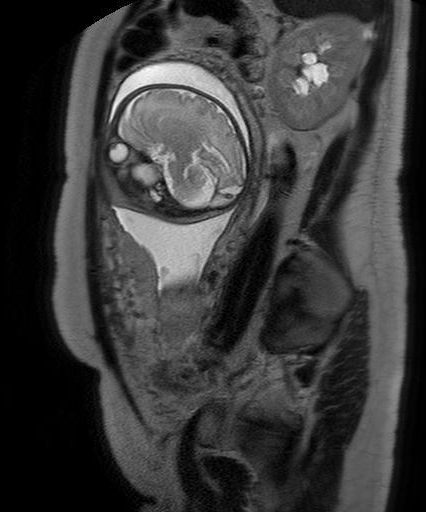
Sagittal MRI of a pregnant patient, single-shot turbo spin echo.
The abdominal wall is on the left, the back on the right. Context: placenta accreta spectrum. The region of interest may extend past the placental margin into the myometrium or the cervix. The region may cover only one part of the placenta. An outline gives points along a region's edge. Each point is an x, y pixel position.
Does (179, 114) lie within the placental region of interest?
No, it is outside.
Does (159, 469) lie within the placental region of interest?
No, it lies outside the region.
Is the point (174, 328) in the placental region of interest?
Yes, it is inside.
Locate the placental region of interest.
Placental region of interest: outline (106, 202) (152, 262) (157, 295) (160, 284) (195, 283) (224, 231) (244, 216) (240, 239) (215, 295) (198, 368) (166, 393) (156, 392) (134, 377) (121, 364) (114, 347) (99, 271) (99, 225).